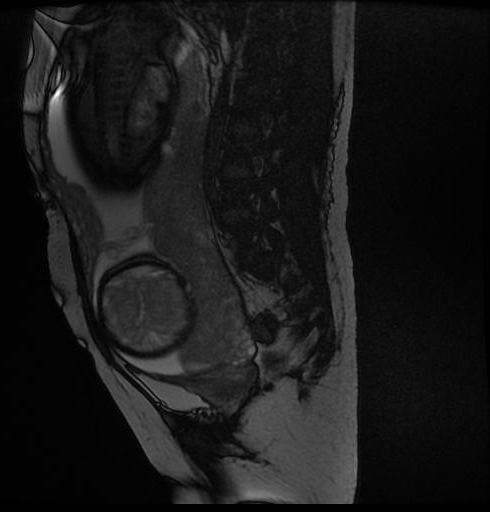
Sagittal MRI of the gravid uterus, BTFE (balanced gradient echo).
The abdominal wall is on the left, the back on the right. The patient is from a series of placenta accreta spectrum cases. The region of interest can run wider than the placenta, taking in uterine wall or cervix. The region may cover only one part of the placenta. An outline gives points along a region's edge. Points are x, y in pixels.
Placenta accreta region of interest: outline (201, 50) (207, 58) (211, 104) (201, 184) (213, 234) (257, 352) (252, 359) (258, 370) (253, 387) (233, 397) (208, 394) (186, 375) (180, 358) (198, 323) (198, 301) (186, 269) (171, 254) (154, 246) (159, 222) (143, 219) (144, 191) (171, 143) (183, 92) (184, 62).
The region fills about 7% of the picture. It spans about 70% of the picture's height.